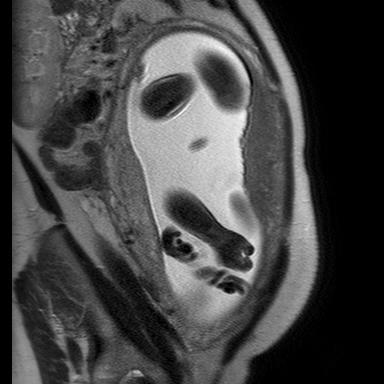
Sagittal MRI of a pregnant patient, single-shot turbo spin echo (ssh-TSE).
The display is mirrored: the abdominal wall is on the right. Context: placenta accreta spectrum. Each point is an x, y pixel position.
{"maternal bowel": "(80, 56)", "fetal limb": "(163, 98) and (229, 245)", "amniotic fluid": "(158, 145) and (216, 171)", "placenta": "(142, 216)"}